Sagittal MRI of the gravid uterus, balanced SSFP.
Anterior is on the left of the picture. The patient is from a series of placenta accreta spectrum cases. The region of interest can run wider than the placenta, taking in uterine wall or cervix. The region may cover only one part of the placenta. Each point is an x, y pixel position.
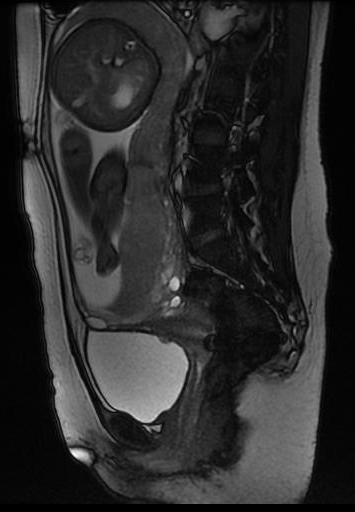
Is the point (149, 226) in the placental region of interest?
Yes.
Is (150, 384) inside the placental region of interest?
No, it lies outside the region.
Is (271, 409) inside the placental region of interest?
No.